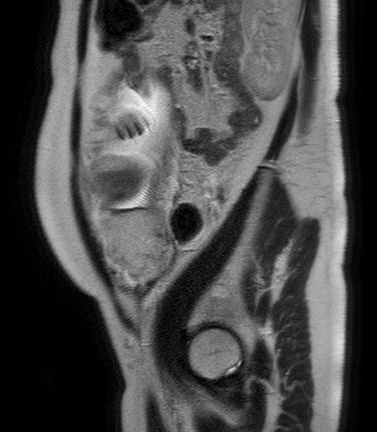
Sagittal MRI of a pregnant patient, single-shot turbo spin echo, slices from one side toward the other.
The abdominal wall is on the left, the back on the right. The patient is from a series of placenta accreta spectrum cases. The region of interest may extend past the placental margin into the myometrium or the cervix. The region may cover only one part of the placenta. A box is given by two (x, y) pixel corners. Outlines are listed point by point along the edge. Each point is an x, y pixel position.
Image 1: region of interest for placenta accreta, box (91, 208)-(174, 286).
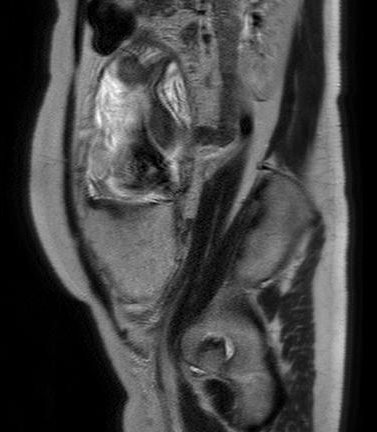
Image 2: region of interest, box (77, 201)-(178, 299).
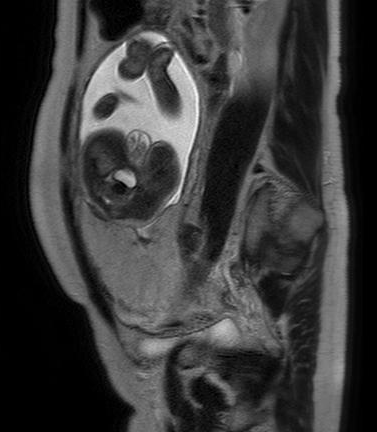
Image 3: region of interest, box (81, 202)-(187, 314).
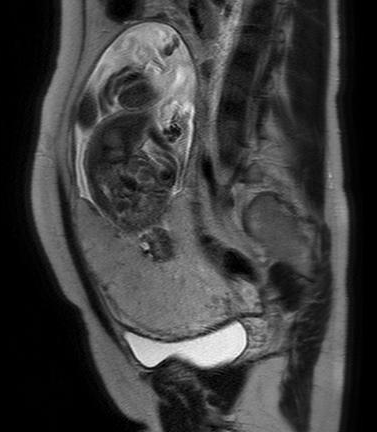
Image 4: region of interest, outline (186, 193) (200, 241) (232, 287) (237, 309) (225, 323) (192, 337) (161, 338) (123, 324) (105, 305) (75, 239) (77, 208) (81, 197) (146, 257) (166, 261) (178, 249) (168, 229) (169, 211).
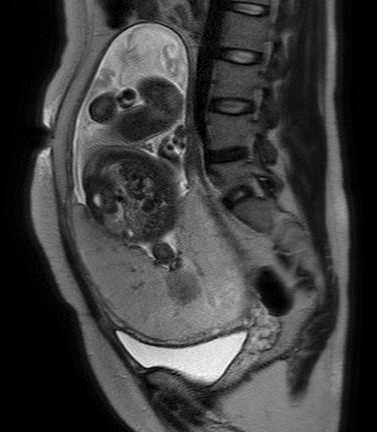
Image 5: region of interest, box (66, 196)-(249, 345).
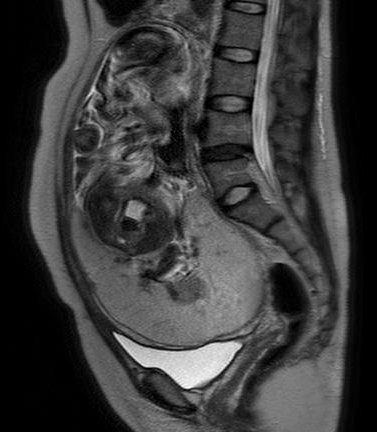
Image 6: region of interest, outline (198, 191) (259, 245) (280, 329) (254, 338) (240, 334) (189, 347) (153, 347) (99, 308) (71, 252) (71, 213) (76, 207) (99, 246) (135, 261) (140, 276) (161, 282) (187, 279) (197, 266) (199, 244) (183, 210) (188, 195).
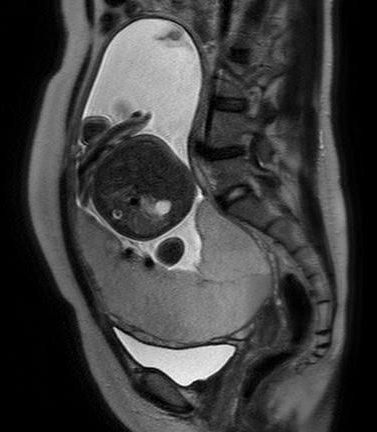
Image 7: region of interest, outline (211, 199) (220, 212) (265, 243) (276, 260) (288, 335) (282, 350) (223, 341) (176, 348) (133, 337) (108, 316) (84, 267) (70, 224) (74, 207) (113, 236) (118, 256) (136, 259) (147, 270) (197, 275) (203, 237) (196, 211).
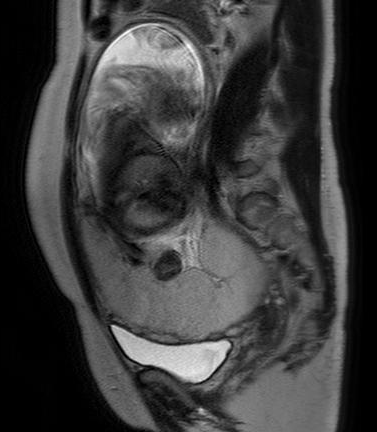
Image 8: region of interest, outline (219, 208) (258, 244) (276, 271) (285, 318) (276, 346) (262, 348) (252, 326) (208, 341) (170, 343) (119, 324) (87, 270) (78, 211) (101, 225) (135, 268) (148, 268) (164, 281) (187, 269) (202, 270) (215, 282) (221, 277) (201, 265) (198, 244) (205, 223) (221, 218).
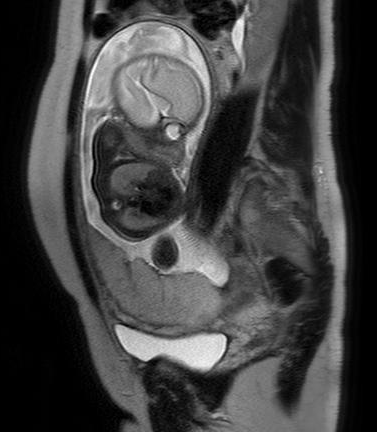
Image 9: region of interest, outline (89, 225) (119, 248) (125, 263) (140, 259) (162, 276) (190, 273) (225, 287) (236, 261) (260, 275) (262, 288) (219, 326) (173, 336) (132, 327) (112, 312) (98, 281) (87, 250).